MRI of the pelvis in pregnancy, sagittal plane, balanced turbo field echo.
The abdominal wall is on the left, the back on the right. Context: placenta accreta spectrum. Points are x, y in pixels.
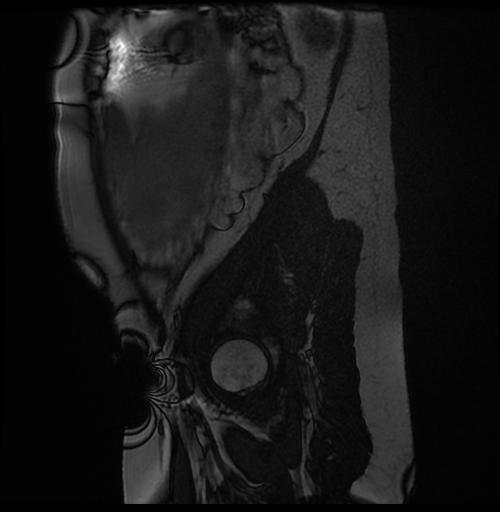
Subcutaneous fat: (376, 88) and (151, 462).
Placenta: (195, 140).
Gluteal muscle: (314, 237) and (335, 359).
Iliopsoas muscle: (258, 262).
Hip bone: (265, 323).